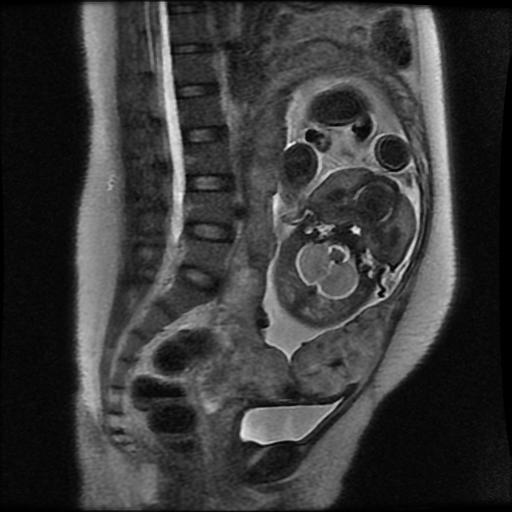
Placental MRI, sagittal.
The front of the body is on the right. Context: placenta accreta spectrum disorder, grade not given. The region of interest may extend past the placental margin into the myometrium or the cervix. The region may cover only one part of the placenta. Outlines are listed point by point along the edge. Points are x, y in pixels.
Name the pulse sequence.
Single-shot turbo spin echo.
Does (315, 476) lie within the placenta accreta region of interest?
No.
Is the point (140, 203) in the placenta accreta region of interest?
No, it lies outside the region.
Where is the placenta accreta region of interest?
Placenta accreta region of interest: outline 292,90 272,92 248,135 237,243 217,330 202,366 205,404 216,408 240,399 332,398 354,386 381,341 394,304 371,305 339,331 305,341 289,361 257,336 255,310 274,246 269,202.